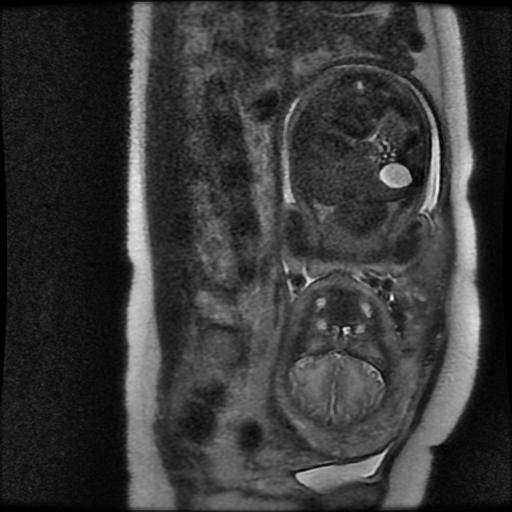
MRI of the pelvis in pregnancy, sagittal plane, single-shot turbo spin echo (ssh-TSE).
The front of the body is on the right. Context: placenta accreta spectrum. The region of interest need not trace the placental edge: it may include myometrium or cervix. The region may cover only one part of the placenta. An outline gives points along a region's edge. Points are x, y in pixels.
At its thickest the placenta accreta region of interest measures about 15% of its long extent. It takes up about 3% of the picture's area.
{"placenta accreta region of interest": "outline (439, 215) (427, 252) (406, 282) (407, 347) (395, 395) (362, 422) (337, 432) (312, 429) (288, 414) (276, 401) (286, 429) (316, 454) (356, 454) (386, 445) (413, 407) (436, 316) (438, 283) (446, 257)"}